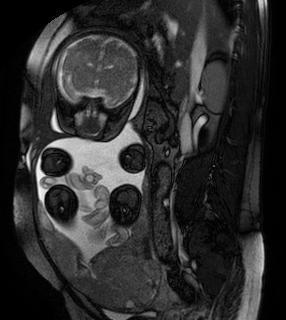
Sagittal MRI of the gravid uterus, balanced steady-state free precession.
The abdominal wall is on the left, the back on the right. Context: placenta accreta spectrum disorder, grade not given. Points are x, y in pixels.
Position of the fetal brain: (123, 64) and (95, 73).
Position of the maternal bowel: (158, 75).
Position of the amniotic fluid: (100, 157).
Position of the umbilical cord: (100, 192).
Position of the gluteal muscle: (215, 259).
Position of the placenta: (115, 284).